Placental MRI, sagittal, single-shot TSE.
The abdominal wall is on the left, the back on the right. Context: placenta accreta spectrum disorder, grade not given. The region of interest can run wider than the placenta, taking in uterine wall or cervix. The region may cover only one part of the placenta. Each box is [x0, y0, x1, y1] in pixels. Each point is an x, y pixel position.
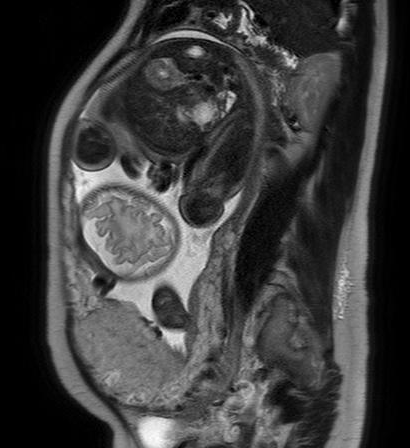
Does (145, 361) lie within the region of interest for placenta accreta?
Yes.
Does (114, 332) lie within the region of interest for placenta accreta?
Yes.
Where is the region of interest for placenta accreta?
Region of interest for placenta accreta: box [74, 300, 183, 402].